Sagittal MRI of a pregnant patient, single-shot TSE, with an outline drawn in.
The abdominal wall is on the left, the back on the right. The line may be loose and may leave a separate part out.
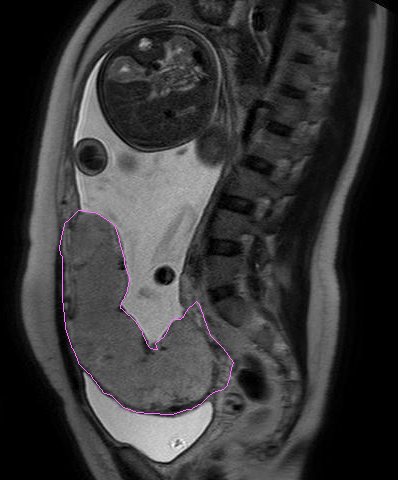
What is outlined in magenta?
The placenta accreta region of interest. It spans about 40% of the picture's height.